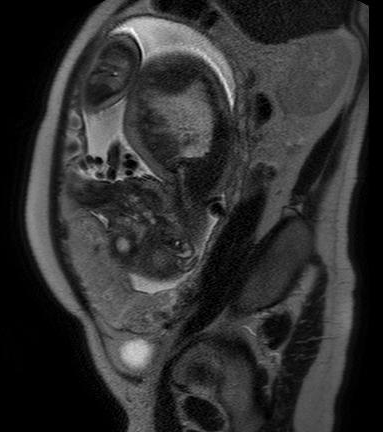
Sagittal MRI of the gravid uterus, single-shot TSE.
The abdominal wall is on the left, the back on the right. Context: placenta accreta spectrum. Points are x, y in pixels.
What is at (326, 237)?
Subcutaneous fat.
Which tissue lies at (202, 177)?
Fetal limb.
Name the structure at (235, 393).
Femoral head.
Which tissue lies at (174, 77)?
Fetal trunk.
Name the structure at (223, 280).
Iliopsoas muscle.